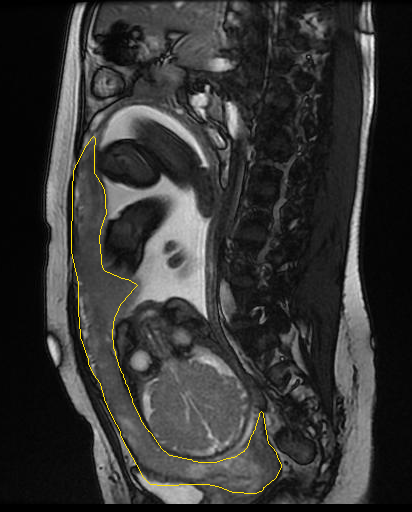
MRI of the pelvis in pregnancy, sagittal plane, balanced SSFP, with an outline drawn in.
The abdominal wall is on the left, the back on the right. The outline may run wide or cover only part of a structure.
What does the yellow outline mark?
The region of interest for placenta accreta. It spans about 70% of the picture's height.